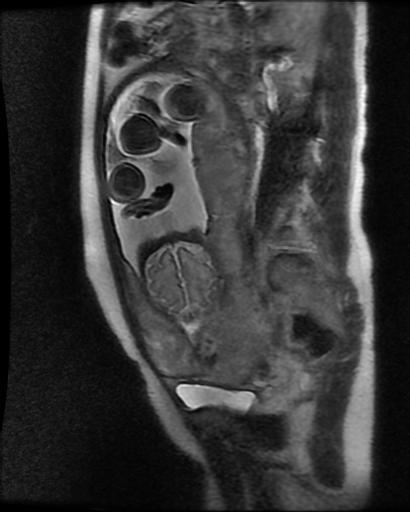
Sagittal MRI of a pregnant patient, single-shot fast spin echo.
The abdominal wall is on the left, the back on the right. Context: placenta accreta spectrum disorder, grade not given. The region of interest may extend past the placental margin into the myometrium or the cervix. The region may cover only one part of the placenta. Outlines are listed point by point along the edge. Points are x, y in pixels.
Position of the region of interest for placenta accreta: outline 215,83 240,108 249,140 244,231 261,298 276,329 267,380 252,388 222,387 199,376 163,374 143,354 127,312 121,279 122,259 132,268 144,301 154,312 169,316 192,347 218,312 227,293 228,274 214,250 212,216 195,147 196,126 207,119.
The region spans about 60% of the picture's height. It fills about 8% of the picture.